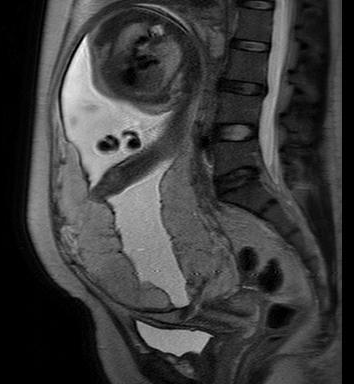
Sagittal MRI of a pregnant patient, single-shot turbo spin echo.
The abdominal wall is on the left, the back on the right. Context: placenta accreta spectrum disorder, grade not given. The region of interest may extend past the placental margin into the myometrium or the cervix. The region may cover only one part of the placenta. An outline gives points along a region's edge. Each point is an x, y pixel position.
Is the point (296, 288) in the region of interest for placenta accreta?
No, it lies outside the region.
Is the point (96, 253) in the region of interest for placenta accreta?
Yes.
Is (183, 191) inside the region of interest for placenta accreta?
Yes, it is inside.
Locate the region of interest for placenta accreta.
Region of interest for placenta accreta: outline 63,140 80,158 87,193 111,211 118,252 132,263 135,283 153,283 172,307 187,306 190,298 172,237 162,221 160,187 191,142 200,154 207,195 233,252 237,291 250,290 261,297 258,332 247,339 228,338 204,327 152,318 126,310 92,283 55,235 52,167.